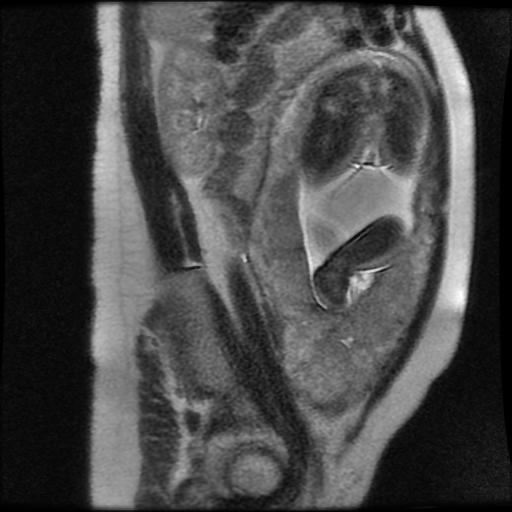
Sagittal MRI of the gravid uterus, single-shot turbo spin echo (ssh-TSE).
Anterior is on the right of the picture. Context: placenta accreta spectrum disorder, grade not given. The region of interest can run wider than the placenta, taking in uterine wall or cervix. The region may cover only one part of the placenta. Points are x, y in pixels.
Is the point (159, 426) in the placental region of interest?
No, it lies outside the region.
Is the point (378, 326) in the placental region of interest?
Yes, it is inside.